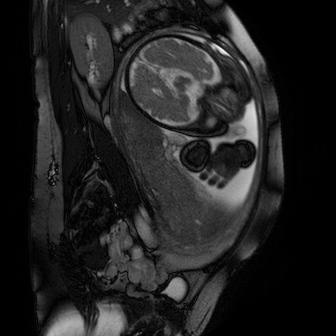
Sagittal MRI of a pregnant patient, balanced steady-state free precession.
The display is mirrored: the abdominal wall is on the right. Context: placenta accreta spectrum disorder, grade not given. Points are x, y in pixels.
Maternal kidney: (78, 30).
Paraspinal muscle: (59, 56).
Fetal brain: (147, 68).
Placenta: (120, 105).
Iliopsoas muscle: (79, 154) and (123, 204).
Maternal bowel: (139, 270).